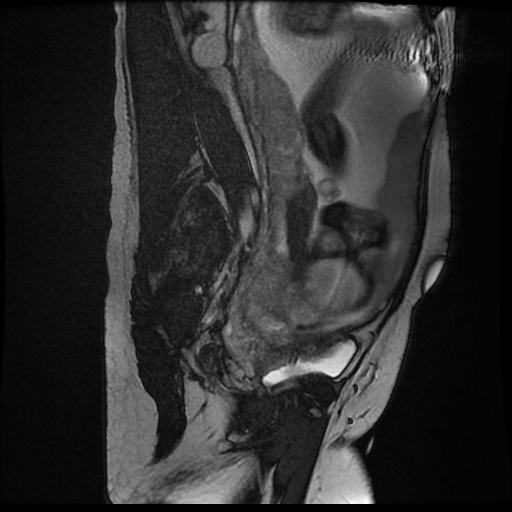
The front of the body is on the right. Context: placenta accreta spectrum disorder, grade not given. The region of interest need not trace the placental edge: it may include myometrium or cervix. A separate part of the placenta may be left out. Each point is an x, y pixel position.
MRI of the pelvis in pregnancy, sagittal plane, balanced turbo field echo.
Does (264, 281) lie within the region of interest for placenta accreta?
Yes, it lies within the region.